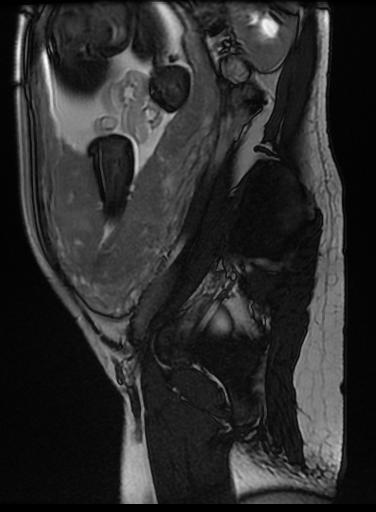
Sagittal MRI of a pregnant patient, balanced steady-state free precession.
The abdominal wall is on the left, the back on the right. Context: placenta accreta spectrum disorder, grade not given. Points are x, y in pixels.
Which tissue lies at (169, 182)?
Placenta.
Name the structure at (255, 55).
Maternal kidney.
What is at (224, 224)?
Iliopsoas muscle.
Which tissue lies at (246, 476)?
Subcutaneous fat.
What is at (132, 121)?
Umbilical cord.